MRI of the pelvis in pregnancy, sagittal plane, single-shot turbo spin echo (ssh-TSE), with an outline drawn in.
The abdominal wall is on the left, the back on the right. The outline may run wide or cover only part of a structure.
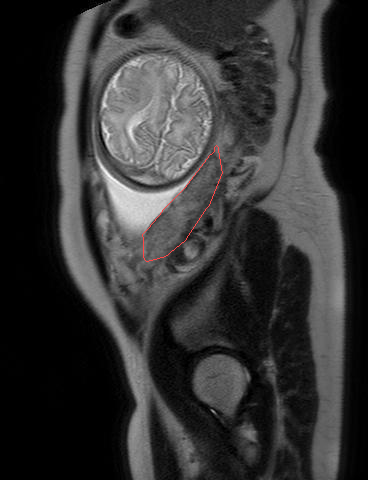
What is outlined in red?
The placental region of interest. From top to bottom the region covers roughly 25% of the picture. It fills about 2% of the picture.